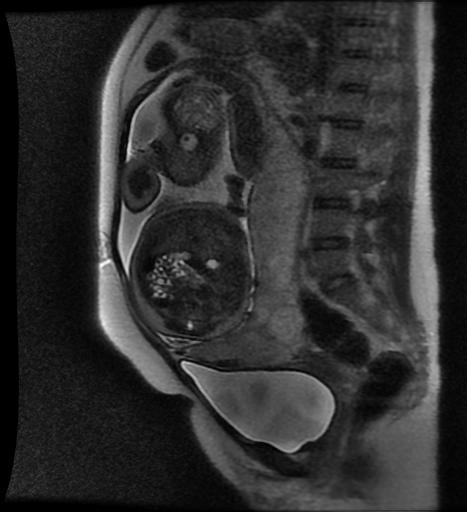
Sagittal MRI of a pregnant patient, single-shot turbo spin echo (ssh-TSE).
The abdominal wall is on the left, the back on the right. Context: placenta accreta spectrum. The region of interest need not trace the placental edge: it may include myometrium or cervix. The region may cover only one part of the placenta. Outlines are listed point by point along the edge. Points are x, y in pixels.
The placental region of interest spans about 55% of the picture's height.
{"placental region of interest": "outline 269,104 303,157 307,197 296,275 306,337 314,350 358,373 361,389 349,394 331,392 305,372 222,367 186,350 238,333 251,314 257,281 248,202 266,147"}